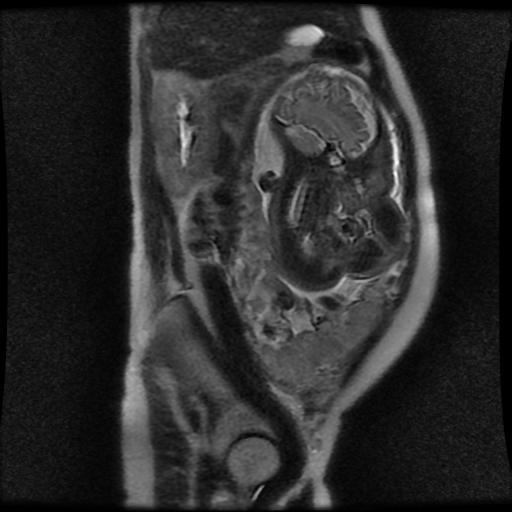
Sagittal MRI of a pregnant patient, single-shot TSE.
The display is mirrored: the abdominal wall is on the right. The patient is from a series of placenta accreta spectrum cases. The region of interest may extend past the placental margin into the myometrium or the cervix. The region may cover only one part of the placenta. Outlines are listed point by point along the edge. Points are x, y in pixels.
The region of interest for placenta accreta spans about 45% of the picture's height. It takes up about 5% of the picture's area.
{"region of interest for placenta accreta": "outline 241,172 231,282 247,326 277,381 301,395 325,386 390,311 397,268 374,280 361,301 344,305 329,326 289,336 283,314 285,290 271,280 265,225 257,211 255,191"}